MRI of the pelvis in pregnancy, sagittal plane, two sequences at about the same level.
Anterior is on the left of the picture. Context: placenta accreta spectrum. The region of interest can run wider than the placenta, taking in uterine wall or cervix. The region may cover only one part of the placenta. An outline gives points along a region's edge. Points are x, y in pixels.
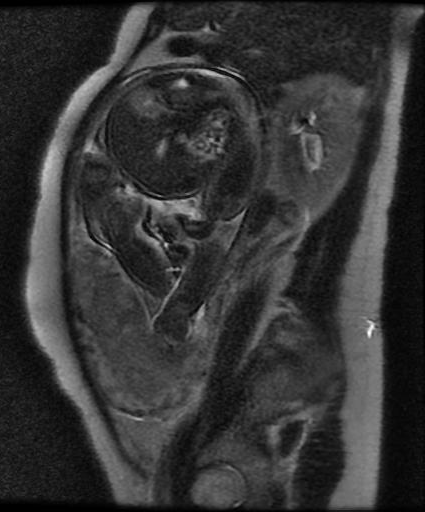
Image 1, single-shot TSE: placental region of interest, outline 88,236 146,303 152,338 180,346 197,333 210,341 202,390 187,411 139,417 115,408 93,381 75,339 68,297 69,260.
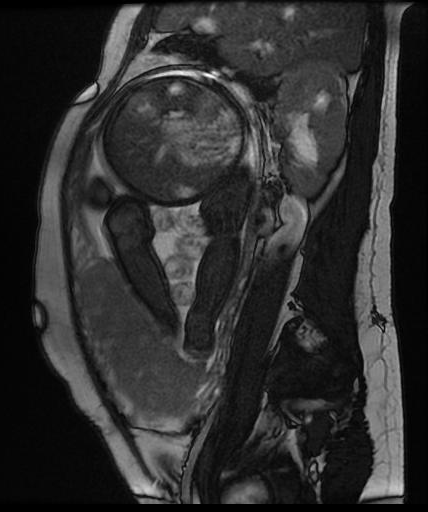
Image 2, balanced turbo field echo: region of interest, outline 104,258 179,359 205,363 220,374 212,408 185,432 132,426 109,396 74,295 75,272.